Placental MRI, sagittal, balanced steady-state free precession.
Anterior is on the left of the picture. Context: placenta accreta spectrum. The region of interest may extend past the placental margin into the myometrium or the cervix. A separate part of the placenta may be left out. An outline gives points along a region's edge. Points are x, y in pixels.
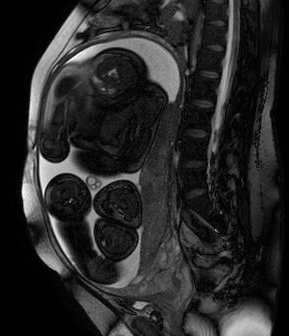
Measurements: The region of interest for placenta accreta takes up about 7% of the picture's area. From top to bottom the region covers roughly 65% of the picture.
Region of interest for placenta accreta: outline (182, 101) (169, 157) (168, 198) (169, 212) (174, 216) (179, 245) (194, 285) (187, 306) (172, 314) (153, 301) (116, 295) (126, 289) (139, 267) (143, 230) (143, 193) (139, 176) (153, 147) (163, 113) (170, 103).